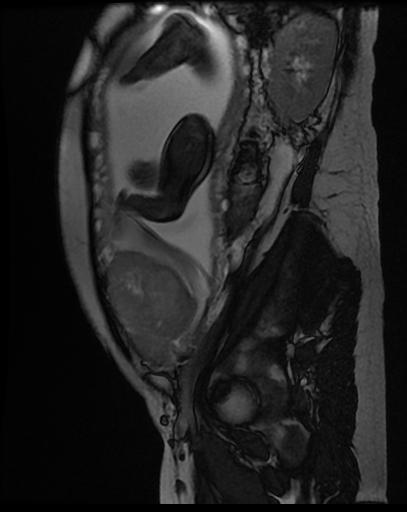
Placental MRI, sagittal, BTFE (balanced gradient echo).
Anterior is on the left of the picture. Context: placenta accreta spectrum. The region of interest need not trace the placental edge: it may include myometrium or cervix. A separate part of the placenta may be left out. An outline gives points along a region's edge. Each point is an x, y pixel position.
Position of the region of interest for placenta accreta: outline 121,211 191,264 206,283 202,328 191,350 175,367 163,370 143,364 110,308 105,247 108,231.
The region is at most about 55% as thick as it is long.